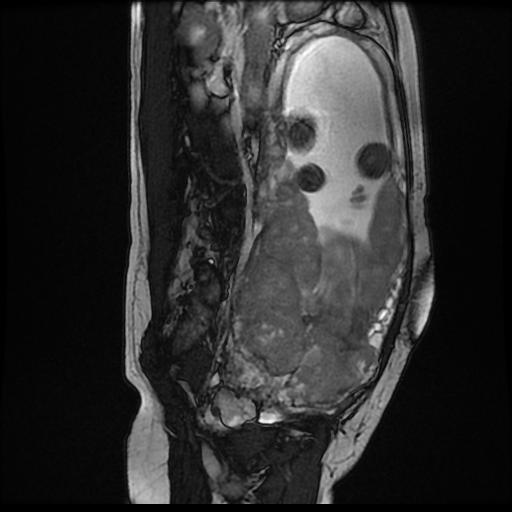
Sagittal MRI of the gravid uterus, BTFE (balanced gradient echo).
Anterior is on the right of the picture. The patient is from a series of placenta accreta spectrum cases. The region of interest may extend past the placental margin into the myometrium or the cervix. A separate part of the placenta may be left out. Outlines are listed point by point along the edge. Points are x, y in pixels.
Region of interest for placenta accreta: outline (270, 111) (256, 162) (258, 227) (229, 312) (224, 379) (250, 401) (321, 410) (366, 390) (373, 377) (403, 278) (405, 213) (390, 176) (372, 223) (371, 260) (360, 292) (339, 312) (318, 303) (311, 293) (316, 237).
- From top to bottom the region covers roughly 60% of the picture.